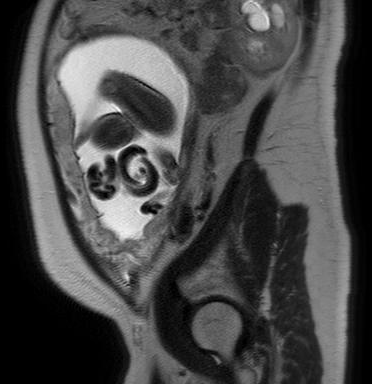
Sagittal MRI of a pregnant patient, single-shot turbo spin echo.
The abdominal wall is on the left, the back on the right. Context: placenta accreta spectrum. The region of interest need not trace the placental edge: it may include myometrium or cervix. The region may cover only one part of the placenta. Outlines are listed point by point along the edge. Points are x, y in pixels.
The placental region of interest fills about 4% of the picture.
Placental region of interest: outline 50,79 59,88 67,103 73,157 95,224 110,230 118,245 142,239 148,222 159,218 167,210 161,245 148,264 131,269 97,252 74,223 58,178 47,131 44,91.